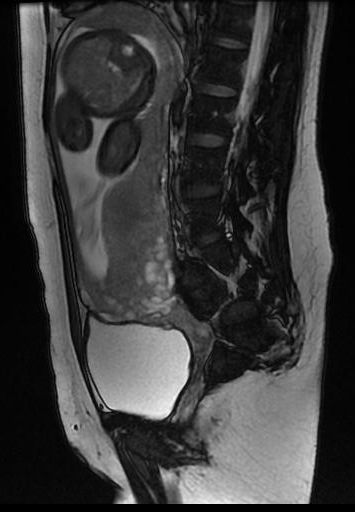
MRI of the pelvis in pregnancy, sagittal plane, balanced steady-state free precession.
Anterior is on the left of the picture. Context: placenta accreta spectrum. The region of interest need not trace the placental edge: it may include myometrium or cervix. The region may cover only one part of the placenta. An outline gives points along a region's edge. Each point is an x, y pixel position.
Position of the placental region of interest: outline 166,104 174,308 152,325 108,324 80,295 84,283 106,278 103,202 140,158 147,113.
- The region takes up about 7% of the picture's area.
- At its thickest the region measures about 30% of its long extent.